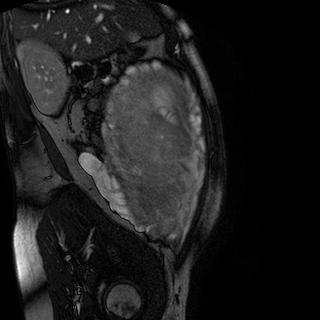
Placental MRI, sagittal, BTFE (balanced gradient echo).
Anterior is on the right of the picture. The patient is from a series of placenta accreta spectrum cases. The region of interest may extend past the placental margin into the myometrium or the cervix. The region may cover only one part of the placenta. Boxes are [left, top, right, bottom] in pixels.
{"placenta accreta region of interest": "box [99, 60, 204, 249]"}
The region takes up about 13% of the picture's area.